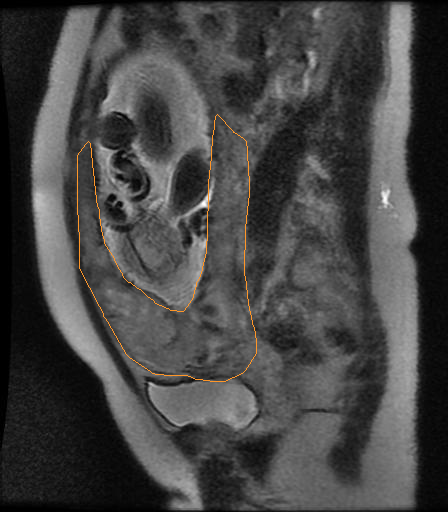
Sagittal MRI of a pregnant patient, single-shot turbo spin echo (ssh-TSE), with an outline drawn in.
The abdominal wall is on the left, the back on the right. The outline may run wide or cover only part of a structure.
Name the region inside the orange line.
The placental region of interest. It takes up about 9% of the picture's area. From top to bottom the region covers roughly 50% of the picture.